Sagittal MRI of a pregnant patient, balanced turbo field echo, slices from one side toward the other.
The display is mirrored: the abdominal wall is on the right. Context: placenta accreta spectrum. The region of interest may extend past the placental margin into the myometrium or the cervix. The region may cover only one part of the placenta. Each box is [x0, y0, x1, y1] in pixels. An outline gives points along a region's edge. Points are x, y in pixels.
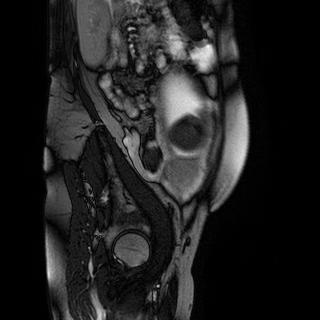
Image 1: placenta accreta region of interest, box [161, 158, 206, 202].
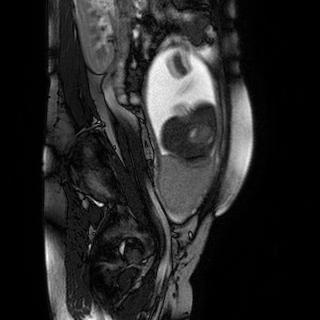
Image 2: region of interest, box [153, 155, 219, 223].
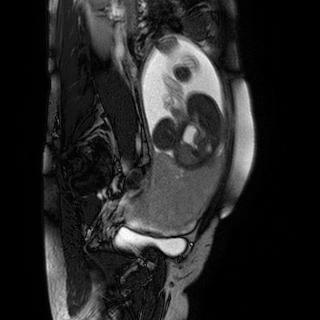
Image 3: region of interest, outline 152,148 149,171 140,187 123,197 118,210 124,223 136,232 160,237 181,235 195,228 211,201 224,168 222,158 211,167 189,171.
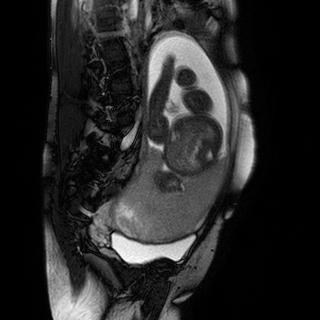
Image 4: region of interest, outline 142,145 128,181 112,198 110,217 117,230 137,242 179,240 196,231 205,218 226,178 230,156 191,180 183,190 163,193 153,181 160,169 160,153.
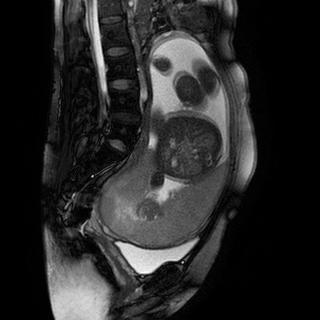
Image 5: region of interest, outline 150,150 132,155 102,184 92,217 83,224 88,236 167,247 189,238 207,219 222,190 229,160 211,175 175,193 163,207 146,196 154,170.
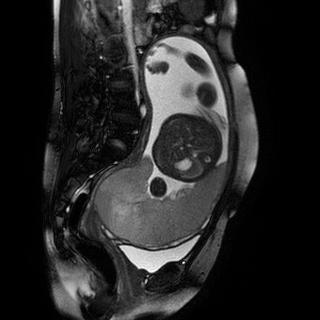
Image 6: region of interest, outline 147,156 122,161 98,180 81,227 89,237 160,249 196,235 205,226 226,180 227,164 208,174 190,194 158,202 146,197 151,173.
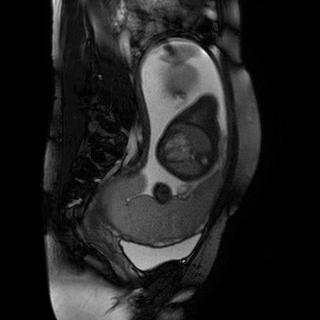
Image 7: region of interest, outline 130,164 101,185 83,220 87,239 94,243 121,239 164,246 201,231 222,186 219,172 185,198 166,205 149,198 126,203 128,196 143,190 146,179.
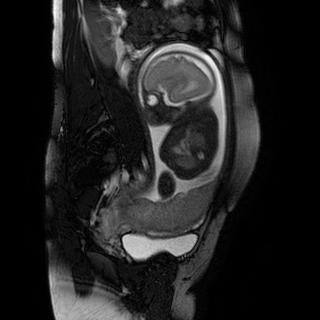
Image 8: region of interest, outline 216,180 164,203 137,200 132,205 123,200 105,212 104,225 110,235 138,230 151,236 191,231 200,226 208,212.